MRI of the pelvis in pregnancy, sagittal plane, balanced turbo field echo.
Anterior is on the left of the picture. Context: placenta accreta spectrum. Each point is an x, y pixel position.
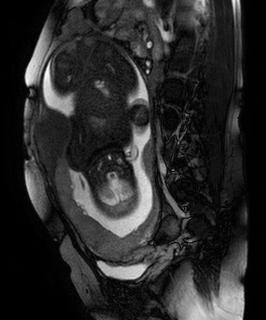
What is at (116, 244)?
Placenta.
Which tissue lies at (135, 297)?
Pubic bone.
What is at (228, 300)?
Subcutaneous fat.
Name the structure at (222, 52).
Paraspinal muscle.